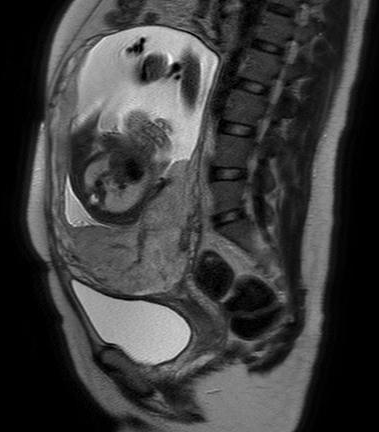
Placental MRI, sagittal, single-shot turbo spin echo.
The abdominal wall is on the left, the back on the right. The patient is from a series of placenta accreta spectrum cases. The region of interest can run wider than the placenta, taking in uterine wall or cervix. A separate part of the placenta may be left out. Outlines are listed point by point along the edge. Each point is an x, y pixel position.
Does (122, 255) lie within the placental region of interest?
Yes.
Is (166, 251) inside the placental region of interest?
Yes.
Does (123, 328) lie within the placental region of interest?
No, it lies outside the region.
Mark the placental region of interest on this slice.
Placental region of interest: outline (72, 80) (75, 96) (63, 175) (68, 224) (135, 228) (166, 174) (184, 161) (199, 161) (200, 226) (191, 281) (218, 305) (220, 337) (196, 338) (193, 328) (166, 305) (99, 291) (79, 281) (62, 259) (50, 193) (50, 123) (56, 86).